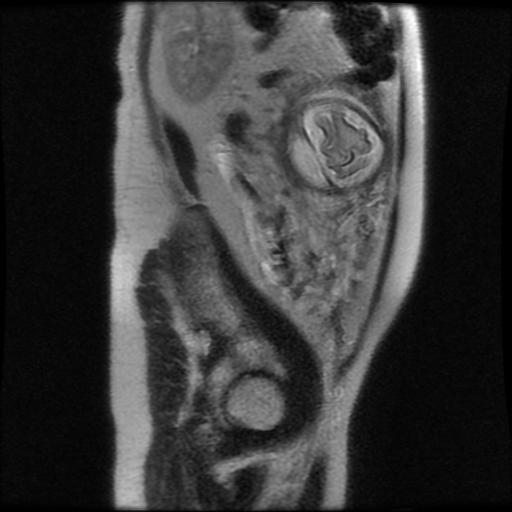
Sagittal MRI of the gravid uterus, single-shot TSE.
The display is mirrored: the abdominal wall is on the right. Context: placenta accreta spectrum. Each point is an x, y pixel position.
Position of the maternal bowel: (299, 55) and (240, 81).
Position of the subcutaneous fat: (142, 174) and (134, 419).
Position of the placenta: (278, 218).
Position of the hip bone: (262, 318) and (234, 439).
Position of the gluteal muscle: (168, 375).